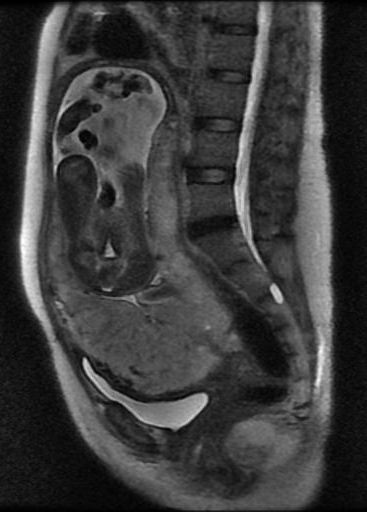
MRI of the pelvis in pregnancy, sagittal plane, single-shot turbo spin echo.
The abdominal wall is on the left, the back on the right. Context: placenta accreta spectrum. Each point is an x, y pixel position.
Position of the maternal bowel: (117, 40).
Position of the amniotic fluid: (134, 122).
Position of the myometrium: (166, 211).
Position of the placenta: (133, 319).
Position of the rectum or sigmoid colon: (264, 335) and (271, 390).